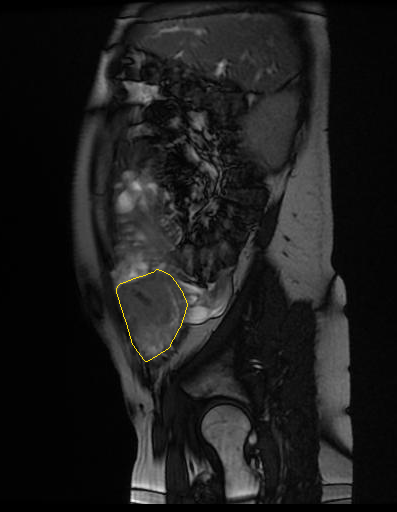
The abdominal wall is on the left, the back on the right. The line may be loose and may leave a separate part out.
MRI of the pelvis in pregnancy, sagittal plane, balanced steady-state free precession, with an outline drawn in.
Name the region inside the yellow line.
The placenta accreta region of interest. It takes up about 2% of the picture's area. It spans about 15% of the picture's height.